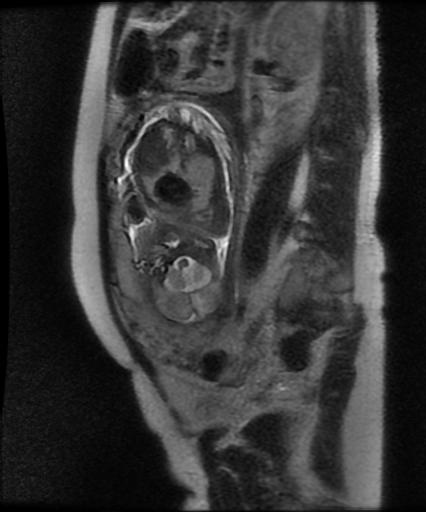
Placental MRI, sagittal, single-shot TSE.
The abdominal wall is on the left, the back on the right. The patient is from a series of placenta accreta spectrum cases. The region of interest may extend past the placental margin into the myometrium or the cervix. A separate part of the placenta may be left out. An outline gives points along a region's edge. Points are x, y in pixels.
Position of the placenta accreta region of interest: outline (116, 220) (137, 286) (155, 310) (173, 321) (189, 323) (218, 313) (201, 352) (188, 361) (171, 362) (155, 355) (129, 325) (111, 283).
- The region fills about 2% of the picture.